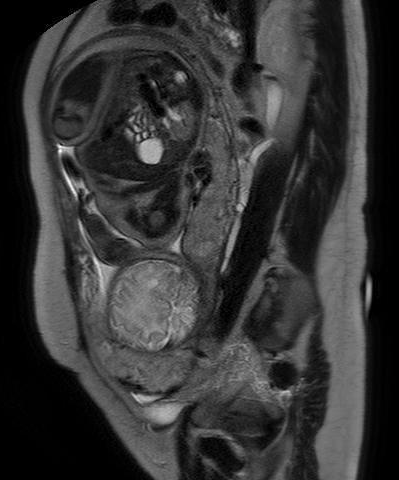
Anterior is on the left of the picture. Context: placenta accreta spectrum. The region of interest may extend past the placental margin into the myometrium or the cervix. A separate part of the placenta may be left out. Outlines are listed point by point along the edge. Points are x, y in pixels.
MRI of the pelvis in pregnancy, sagittal plane, single-shot TSE.
Position of the placenta accreta region of interest: outline 221,108 232,128 236,211 225,241 202,364 177,388 163,394 137,393 109,377 91,349 84,320 85,278 109,335 122,347 139,354 159,355 176,352 190,340 205,318 208,299 203,266 186,252 186,219 211,173 204,131 211,113.
The region takes up about 6% of the picture's area.